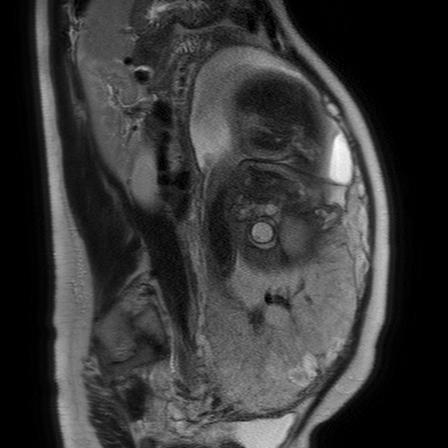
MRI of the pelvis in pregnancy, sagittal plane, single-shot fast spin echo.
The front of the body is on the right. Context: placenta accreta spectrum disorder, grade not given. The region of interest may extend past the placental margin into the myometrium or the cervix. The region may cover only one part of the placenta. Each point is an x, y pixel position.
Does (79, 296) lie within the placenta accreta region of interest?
No, it is outside.
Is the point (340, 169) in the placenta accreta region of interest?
No.
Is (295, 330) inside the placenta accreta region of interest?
Yes, it is inside.